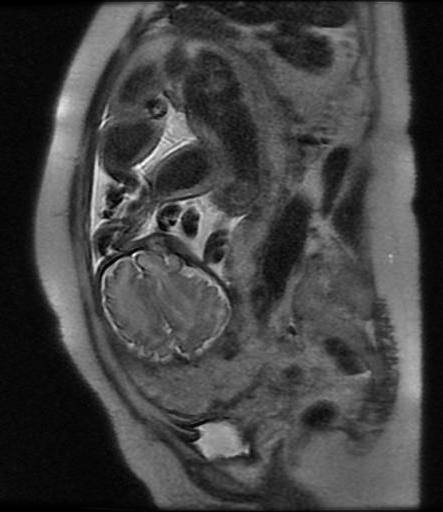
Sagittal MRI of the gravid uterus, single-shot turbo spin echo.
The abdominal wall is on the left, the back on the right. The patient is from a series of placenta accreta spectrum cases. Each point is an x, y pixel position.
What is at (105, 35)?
Subcutaneous fat.
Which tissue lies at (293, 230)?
Iliopsoas muscle.
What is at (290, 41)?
Maternal bowel.
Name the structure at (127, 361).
Myometrium.
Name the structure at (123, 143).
Fetal limb.